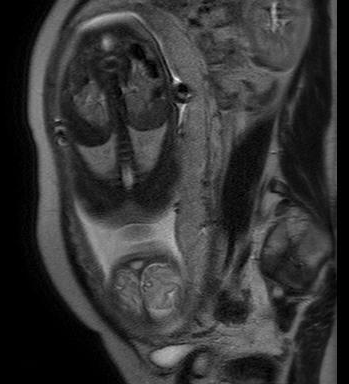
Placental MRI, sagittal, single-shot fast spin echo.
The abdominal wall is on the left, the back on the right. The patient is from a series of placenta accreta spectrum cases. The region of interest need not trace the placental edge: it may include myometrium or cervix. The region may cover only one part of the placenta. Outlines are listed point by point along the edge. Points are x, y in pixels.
Position of the placenta accreta region of interest: outline 146,9 167,14 198,48 210,77 219,118 211,278 201,309 191,322 193,284 176,239 176,213 188,162 184,122 194,98 194,88 175,75 162,39 142,13.
At its thickest the region measures about 15% of its long extent.